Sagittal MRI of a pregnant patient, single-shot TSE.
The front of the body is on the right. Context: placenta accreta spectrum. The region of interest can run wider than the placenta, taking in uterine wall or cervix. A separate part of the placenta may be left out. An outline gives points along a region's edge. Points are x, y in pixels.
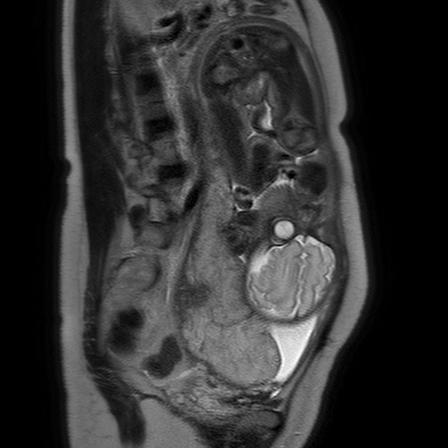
Position of the placental region of interest: outline (210, 147) (205, 148) (205, 189) (196, 233) (180, 281) (180, 338) (192, 362) (212, 382) (237, 390) (250, 389) (278, 371) (278, 353) (265, 329) (248, 314) (242, 299) (241, 267) (219, 241) (232, 212) (232, 197) (227, 177).
The region is at most about 30% as thick as it is long. It fills about 6% of the picture.